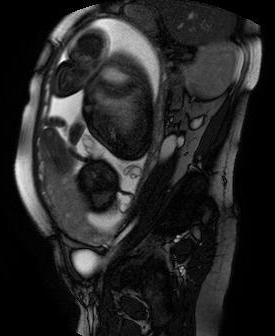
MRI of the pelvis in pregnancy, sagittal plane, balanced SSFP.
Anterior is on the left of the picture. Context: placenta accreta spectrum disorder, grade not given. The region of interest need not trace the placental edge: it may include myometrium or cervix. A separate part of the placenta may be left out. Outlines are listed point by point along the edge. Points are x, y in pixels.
Placenta accreta region of interest: outline 38,139 46,148 55,169 63,177 74,179 88,222 111,234 109,242 104,245 82,243 68,236 56,222 39,185.
Measurements: The region takes up about 3% of the picture's area.